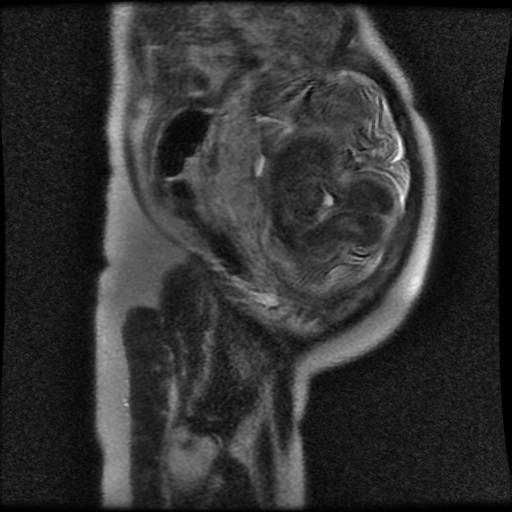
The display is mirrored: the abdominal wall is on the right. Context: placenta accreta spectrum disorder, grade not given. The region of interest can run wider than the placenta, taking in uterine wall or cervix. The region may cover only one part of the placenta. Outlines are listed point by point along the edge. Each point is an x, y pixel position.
Placental MRI, sagittal, single-shot TSE.
The placental region of interest takes up about 3% of the picture's area.
{"placental region of interest": "outline 238,81 209,133 201,172 209,210 238,252 254,262 264,220 251,189 254,137"}